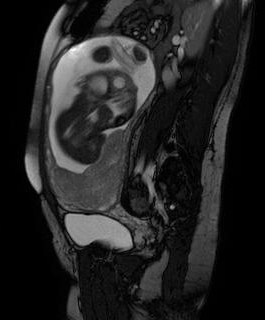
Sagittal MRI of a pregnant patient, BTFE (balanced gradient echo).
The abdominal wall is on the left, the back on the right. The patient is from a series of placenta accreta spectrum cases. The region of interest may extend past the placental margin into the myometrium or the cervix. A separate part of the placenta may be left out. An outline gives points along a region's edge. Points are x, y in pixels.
Placental region of interest: outline 133,125 119,196 123,210 130,217 120,222 105,213 71,213 51,190 48,168 51,160 67,173 80,174 98,161 104,146 116,131.
- The region is at most about 45% as thick as it is long.